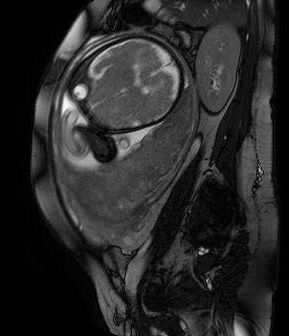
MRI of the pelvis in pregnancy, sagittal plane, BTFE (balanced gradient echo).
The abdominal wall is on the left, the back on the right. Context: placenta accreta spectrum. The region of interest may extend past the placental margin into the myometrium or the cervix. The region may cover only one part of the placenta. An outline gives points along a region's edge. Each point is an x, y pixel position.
Placental region of interest: outline 192,84 198,99 196,133 181,165 150,210 126,222 94,218 67,192 59,176 59,161 70,169 87,172 128,156 170,118 181,105 185,88.
The region takes up about 8% of the picture's area.